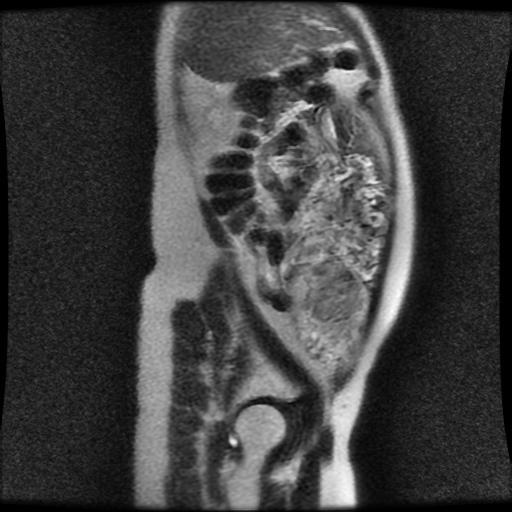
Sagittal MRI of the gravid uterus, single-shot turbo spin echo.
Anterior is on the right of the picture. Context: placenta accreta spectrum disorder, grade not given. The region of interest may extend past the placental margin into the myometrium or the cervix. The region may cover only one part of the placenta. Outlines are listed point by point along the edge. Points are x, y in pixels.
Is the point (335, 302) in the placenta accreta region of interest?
Yes, it is inside.
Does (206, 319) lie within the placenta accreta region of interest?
No, it lies outside the region.
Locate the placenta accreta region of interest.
Placenta accreta region of interest: outline 318,241 298,243 284,265 285,286 310,353 340,359 358,340 369,285 355,264.